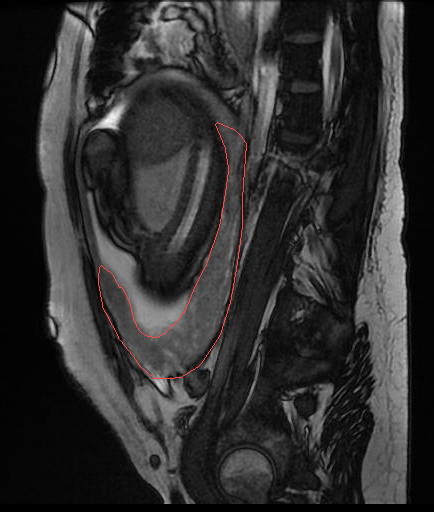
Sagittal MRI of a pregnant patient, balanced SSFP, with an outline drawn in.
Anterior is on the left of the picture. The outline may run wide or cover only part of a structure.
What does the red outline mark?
The region of interest for placenta accreta. From top to bottom the region covers roughly 50% of the picture. It takes up about 4% of the picture's area.